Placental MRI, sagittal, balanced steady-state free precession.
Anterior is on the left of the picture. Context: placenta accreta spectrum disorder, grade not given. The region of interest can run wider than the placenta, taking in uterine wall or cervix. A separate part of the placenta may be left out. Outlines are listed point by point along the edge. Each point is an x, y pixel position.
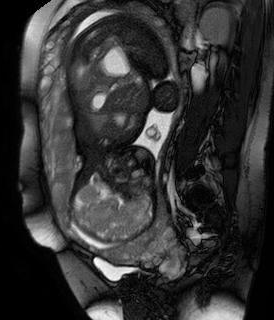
The placenta accreta region of interest takes up about 5% of the picture's area.
{"placenta accreta region of interest": "outline 61,84 73,128 72,140 75,167 66,204 67,222 85,244 98,248 116,248 143,234 154,223 160,208 157,189 157,166 159,169 159,188 166,208 167,226 158,246 142,258 119,263 97,256 70,237 57,217 51,194 47,163 52,131 54,96"}